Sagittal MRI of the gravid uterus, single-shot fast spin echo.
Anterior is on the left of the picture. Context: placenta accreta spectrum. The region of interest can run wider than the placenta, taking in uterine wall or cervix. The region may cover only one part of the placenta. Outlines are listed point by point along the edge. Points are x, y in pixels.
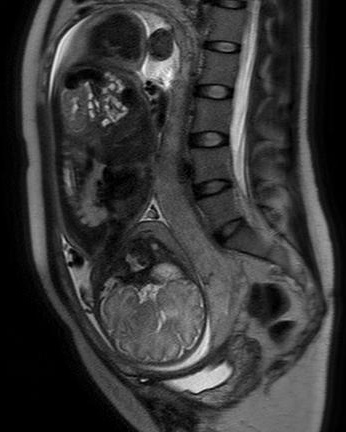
From top to bottom the placental region of interest covers roughly 75% of the picture. It takes up about 6% of the picture's area.
{"placental region of interest": "outline 181,25 192,60 179,163 198,217 215,247 242,271 247,289 236,329 225,347 214,353 212,321 201,279 166,220 154,190 158,153 170,121 182,62 178,33"}